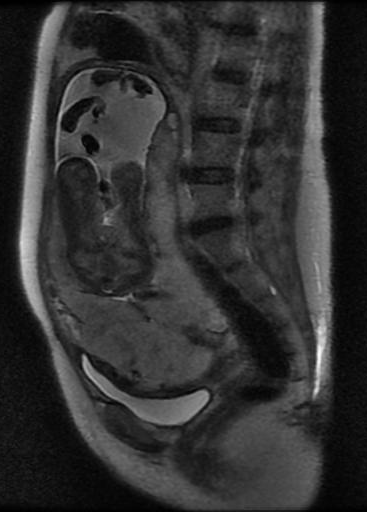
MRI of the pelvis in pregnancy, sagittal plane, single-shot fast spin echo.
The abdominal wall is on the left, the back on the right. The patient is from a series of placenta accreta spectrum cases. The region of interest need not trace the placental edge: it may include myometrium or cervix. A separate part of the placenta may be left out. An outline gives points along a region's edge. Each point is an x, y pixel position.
The placenta accreta region of interest spans about 55% of the picture's height.
Placenta accreta region of interest: outline 173,110 182,134 175,170 181,242 241,355 232,374 152,394 104,376 70,335 54,311 43,270 43,231 52,174 66,258 77,281 102,299 132,302 145,294 155,266 143,219 147,175 160,124.